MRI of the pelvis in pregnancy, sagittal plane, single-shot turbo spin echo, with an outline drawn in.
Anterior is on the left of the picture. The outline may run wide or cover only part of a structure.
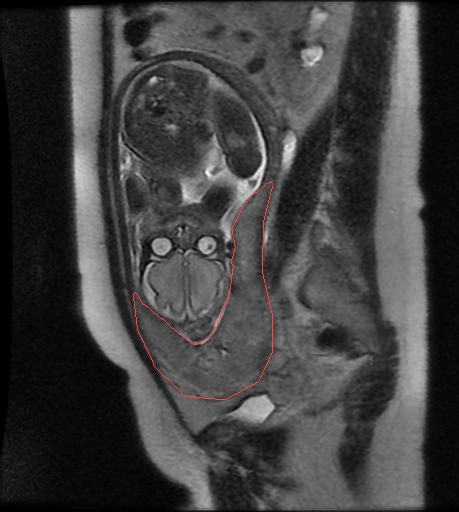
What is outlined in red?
The placental region of interest. It takes up about 5% of the picture's area.